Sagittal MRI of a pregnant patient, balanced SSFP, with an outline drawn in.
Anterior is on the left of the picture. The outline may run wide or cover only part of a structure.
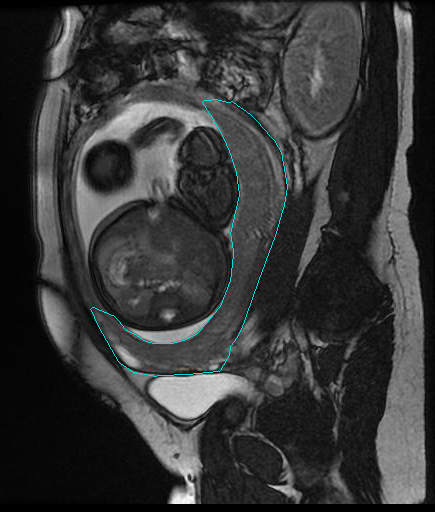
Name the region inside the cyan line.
The placental region of interest. It spans about 55% of the picture's height.